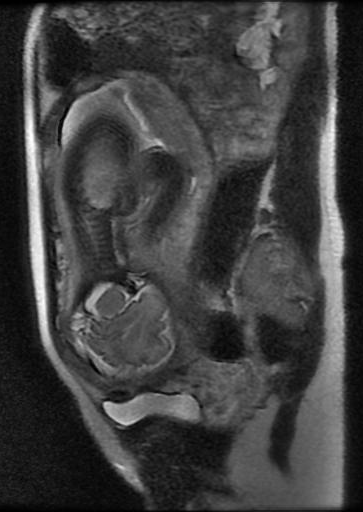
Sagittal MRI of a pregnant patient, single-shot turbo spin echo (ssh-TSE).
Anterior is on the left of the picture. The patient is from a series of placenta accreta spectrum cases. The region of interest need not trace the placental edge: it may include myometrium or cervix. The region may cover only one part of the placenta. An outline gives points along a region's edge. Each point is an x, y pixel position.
Measurements: The region of interest for placenta accreta is at most about 15% as thick as it is long. It takes up about 4% of the picture's area.
Region of interest for placenta accreta: outline 141,72 150,73 175,90 193,113 211,154 212,181 191,259 195,353 193,361 180,365 181,334 177,306 162,276 162,269 164,247 195,195 196,171 173,154 129,98 129,82.